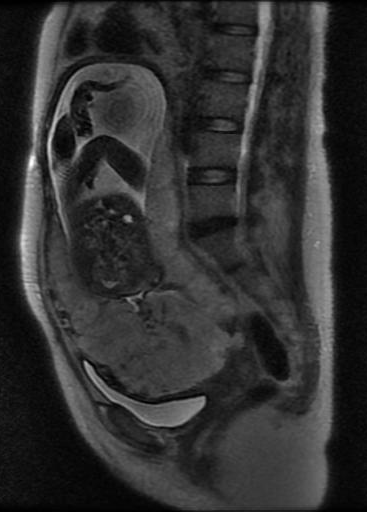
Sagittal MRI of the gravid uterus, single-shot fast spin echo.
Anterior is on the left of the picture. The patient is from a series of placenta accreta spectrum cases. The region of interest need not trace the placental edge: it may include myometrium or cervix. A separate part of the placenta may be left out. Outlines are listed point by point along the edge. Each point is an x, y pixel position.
Position of the placental region of interest: outline 169,126 187,242 234,292 258,371 255,384 240,396 224,395 216,384 156,402 116,391 55,313 43,261 52,208 69,274 91,294 138,312 142,297 162,280 166,267 148,236 147,206 157,136.
- The region takes up about 13% of the picture's area.